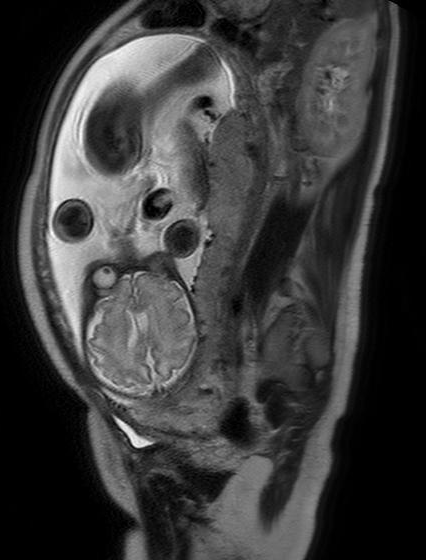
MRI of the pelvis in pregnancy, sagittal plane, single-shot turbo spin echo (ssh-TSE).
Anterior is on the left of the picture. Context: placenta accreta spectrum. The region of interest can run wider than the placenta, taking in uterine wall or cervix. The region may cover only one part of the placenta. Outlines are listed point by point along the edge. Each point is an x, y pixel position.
The placenta accreta region of interest takes up about 6% of the picture's area.
{"placenta accreta region of interest": "outline (241, 112) (263, 114) (265, 148) (260, 196) (228, 288) (235, 362) (232, 399) (220, 411) (211, 433) (194, 438) (166, 435) (137, 425) (117, 409) (137, 409) (175, 395) (189, 377) (198, 351) (196, 293) (213, 241) (211, 164) (216, 129) (231, 113)"}